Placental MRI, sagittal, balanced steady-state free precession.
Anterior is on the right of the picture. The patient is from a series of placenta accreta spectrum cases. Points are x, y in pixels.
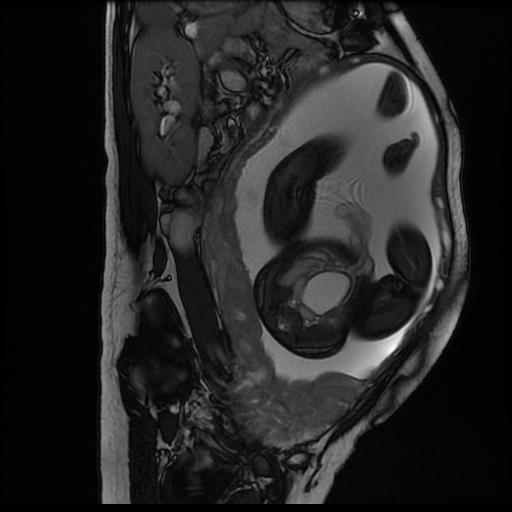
Maternal bowel: (361, 30).
Amniotic fluid: (361, 86), (252, 194) and (363, 356).
Umbilical cord: (328, 220).
Placenta: (235, 331) and (272, 412).
Gluteal muscle: (143, 452).